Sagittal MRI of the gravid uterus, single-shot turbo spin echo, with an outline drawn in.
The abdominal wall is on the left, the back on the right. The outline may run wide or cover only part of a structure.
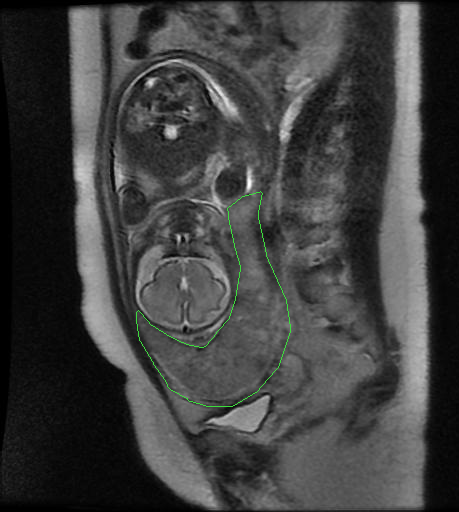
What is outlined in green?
The placental region of interest. It is at most about 30% as thick as it is long. It spans about 40% of the picture's height.